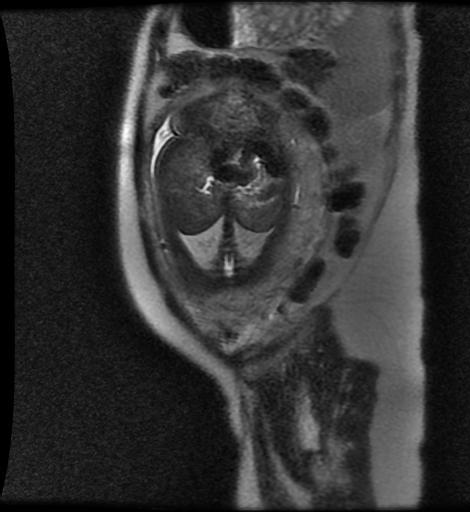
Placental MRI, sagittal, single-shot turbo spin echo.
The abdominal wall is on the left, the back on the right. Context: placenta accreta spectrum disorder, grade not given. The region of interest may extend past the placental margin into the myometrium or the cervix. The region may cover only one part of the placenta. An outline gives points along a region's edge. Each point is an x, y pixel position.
Position of the placental region of interest: outline (288, 110) (304, 124) (326, 171) (323, 237) (274, 307) (264, 330) (250, 346) (232, 352) (221, 349) (196, 325) (164, 271) (170, 268) (183, 289) (200, 298) (256, 289) (277, 264) (297, 212) (301, 187) (298, 165) (278, 124).
- The region is at most about 25% as thick as it is long.